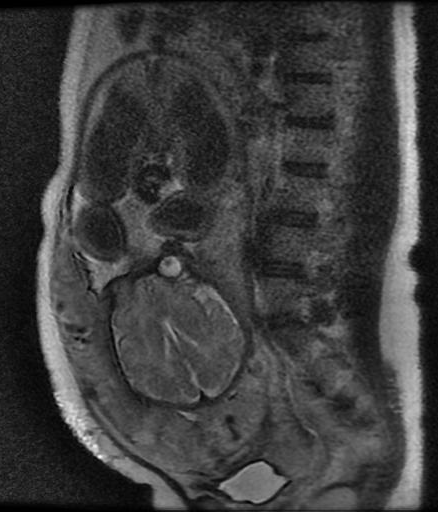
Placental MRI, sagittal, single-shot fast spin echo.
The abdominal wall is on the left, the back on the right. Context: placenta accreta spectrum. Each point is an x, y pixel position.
Subcutaneous fat: (104, 47) and (394, 328).
Fetal trunk: (191, 106) and (209, 151).
Amniotic fluid: (137, 218).
Placenta: (136, 409).